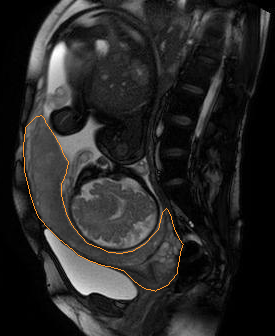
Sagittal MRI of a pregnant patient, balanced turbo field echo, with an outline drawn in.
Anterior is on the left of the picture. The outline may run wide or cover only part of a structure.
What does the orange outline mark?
The placental region of interest. It fills about 7% of the picture. From top to bottom the region covers roughly 50% of the picture.